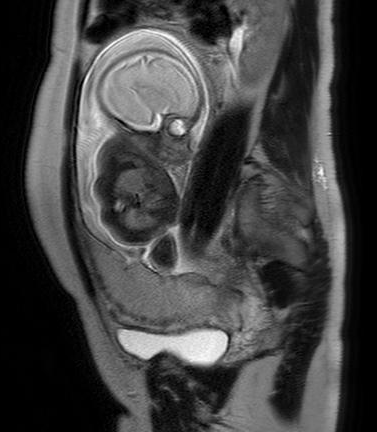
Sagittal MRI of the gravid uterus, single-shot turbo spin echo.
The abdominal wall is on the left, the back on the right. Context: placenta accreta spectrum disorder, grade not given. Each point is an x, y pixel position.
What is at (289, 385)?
Gluteal muscle.
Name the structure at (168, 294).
Placenta.
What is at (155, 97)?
Fetal brain.
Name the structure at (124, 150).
Fetal trunk.
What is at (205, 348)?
Maternal bladder.